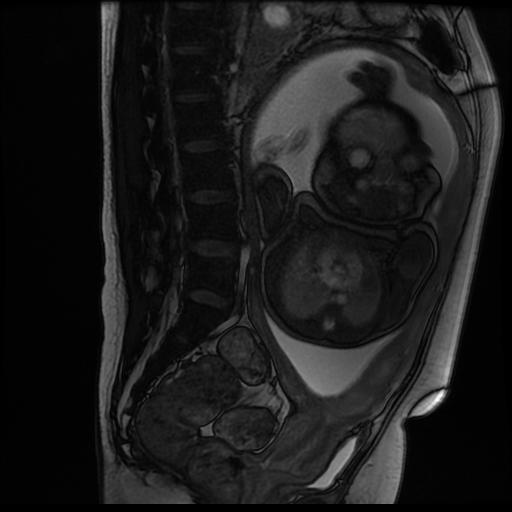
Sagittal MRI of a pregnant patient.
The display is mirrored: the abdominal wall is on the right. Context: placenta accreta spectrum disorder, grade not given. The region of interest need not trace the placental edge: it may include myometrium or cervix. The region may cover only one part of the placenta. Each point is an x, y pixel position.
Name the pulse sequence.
Balanced steady-state free precession.
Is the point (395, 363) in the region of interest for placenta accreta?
Yes.
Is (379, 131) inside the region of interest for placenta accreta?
No, it is outside.
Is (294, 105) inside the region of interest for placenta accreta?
No, it is outside.